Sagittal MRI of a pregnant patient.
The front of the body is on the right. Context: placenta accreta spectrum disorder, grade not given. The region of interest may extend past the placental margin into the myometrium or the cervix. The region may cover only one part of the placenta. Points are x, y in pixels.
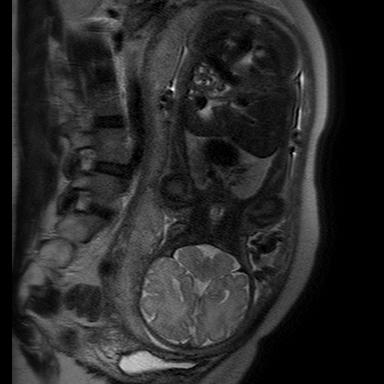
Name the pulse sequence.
Single-shot turbo spin echo.
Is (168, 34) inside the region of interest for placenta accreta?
Yes.
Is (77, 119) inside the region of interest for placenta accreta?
No.